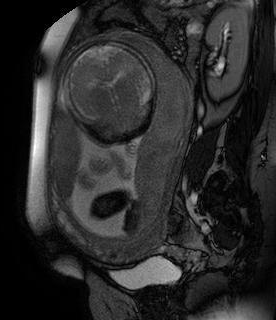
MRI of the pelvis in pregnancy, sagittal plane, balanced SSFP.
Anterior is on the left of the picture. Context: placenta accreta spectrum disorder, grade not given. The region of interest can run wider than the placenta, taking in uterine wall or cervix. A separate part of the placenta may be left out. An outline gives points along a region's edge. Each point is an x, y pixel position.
Region of interest for placenta accreta: outline 124,31 138,33 165,50 189,80 193,107 162,255 120,265 100,262 62,234 49,208 48,170 51,121 57,107 70,119 77,134 79,156 70,191 72,215 92,235 119,239 137,234 142,215 136,161 158,111 158,81 150,61 117,37.
The region fills about 14% of the picture.